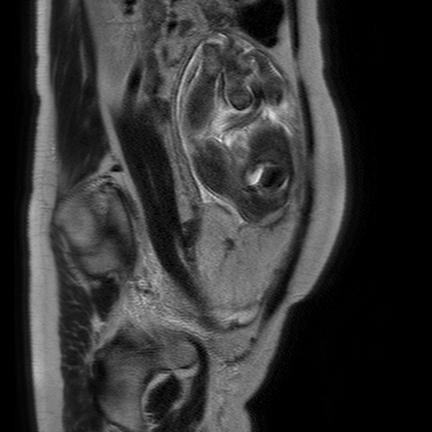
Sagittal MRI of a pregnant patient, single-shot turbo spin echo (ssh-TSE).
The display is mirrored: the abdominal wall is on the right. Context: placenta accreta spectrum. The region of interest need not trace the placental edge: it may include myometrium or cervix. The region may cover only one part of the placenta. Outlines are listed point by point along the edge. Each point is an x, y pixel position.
{"placental region of interest": "outline 296,202 273,227 239,224 226,207 198,204 190,261 209,303 244,302 271,283 296,234"}
The region is at most about 60% as thick as it is long. It spans about 25% of the picture's height.